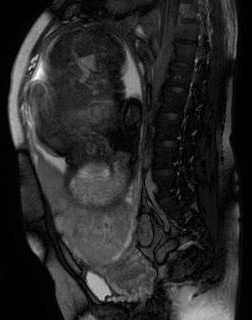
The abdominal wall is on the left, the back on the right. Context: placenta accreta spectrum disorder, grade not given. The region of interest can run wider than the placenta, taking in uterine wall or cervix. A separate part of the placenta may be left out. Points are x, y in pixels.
MRI of the pelvis in pregnancy, sagittal plane.
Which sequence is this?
Balanced SSFP.
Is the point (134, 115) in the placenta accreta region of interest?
No.
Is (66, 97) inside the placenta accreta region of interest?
No, it lies outside the region.
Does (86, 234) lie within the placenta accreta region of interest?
Yes.